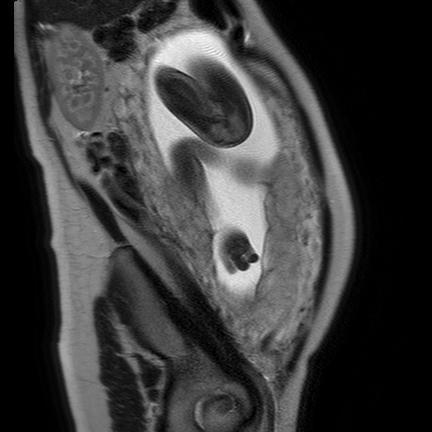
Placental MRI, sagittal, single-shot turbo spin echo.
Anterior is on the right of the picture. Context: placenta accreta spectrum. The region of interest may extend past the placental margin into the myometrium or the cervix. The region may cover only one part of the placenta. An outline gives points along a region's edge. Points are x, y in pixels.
Measurements: The region of interest for placenta accreta fills about 8% of the picture. From top to bottom the region covers roughly 45% of the picture.
Region of interest for placenta accreta: outline (282, 152) (268, 197) (264, 279) (255, 303) (243, 311) (233, 312) (218, 291) (215, 241) (200, 211) (158, 171) (140, 181) (160, 226) (185, 256) (234, 340) (253, 351) (291, 343) (309, 317) (320, 264) (321, 205) (315, 188).